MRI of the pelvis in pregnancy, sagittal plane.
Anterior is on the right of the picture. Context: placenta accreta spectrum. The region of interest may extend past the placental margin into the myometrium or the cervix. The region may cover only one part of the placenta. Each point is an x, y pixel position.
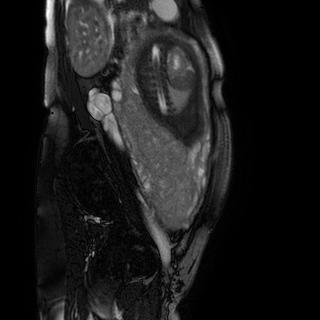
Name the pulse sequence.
Balanced steady-state free precession.
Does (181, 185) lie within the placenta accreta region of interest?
Yes.
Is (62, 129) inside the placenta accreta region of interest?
No, it is outside.
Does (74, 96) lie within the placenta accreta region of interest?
No, it is outside.